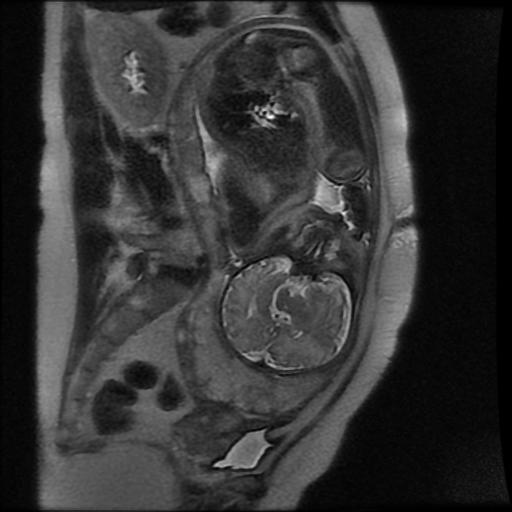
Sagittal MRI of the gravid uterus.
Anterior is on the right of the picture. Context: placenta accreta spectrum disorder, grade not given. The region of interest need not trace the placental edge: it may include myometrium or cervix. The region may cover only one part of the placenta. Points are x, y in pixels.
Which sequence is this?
Single-shot turbo spin echo.
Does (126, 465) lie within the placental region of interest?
No, it lies outside the region.
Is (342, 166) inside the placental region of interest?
No.
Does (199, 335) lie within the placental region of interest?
Yes, it lies within the region.